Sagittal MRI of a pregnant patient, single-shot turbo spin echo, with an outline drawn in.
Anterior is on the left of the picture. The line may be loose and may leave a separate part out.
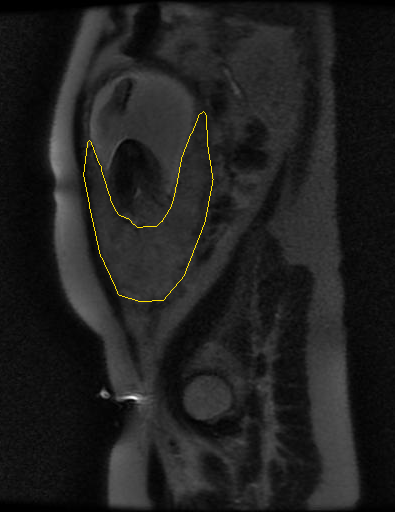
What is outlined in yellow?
The placenta accreta region of interest. It takes up about 5% of the picture's area. It spans about 35% of the picture's height.